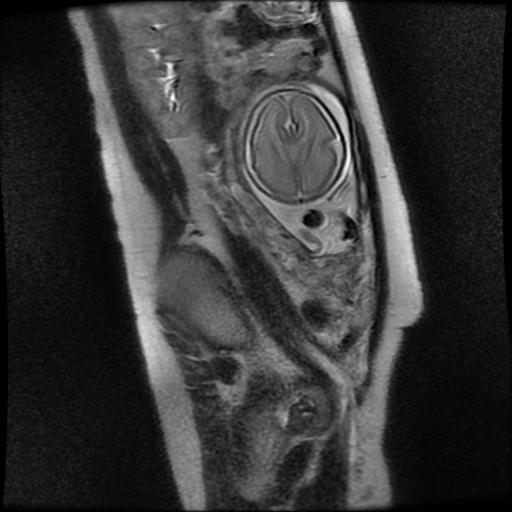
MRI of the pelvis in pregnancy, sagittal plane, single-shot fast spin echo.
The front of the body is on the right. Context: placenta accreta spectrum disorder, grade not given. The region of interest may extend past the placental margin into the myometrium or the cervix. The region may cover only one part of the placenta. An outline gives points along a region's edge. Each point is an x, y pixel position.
- The placental region of interest fills about 2% of the picture.
Placental region of interest: outline 244,186 230,187 244,217 273,256 299,281 345,311 365,294 372,266 372,224 365,199 353,248 317,255 307,251.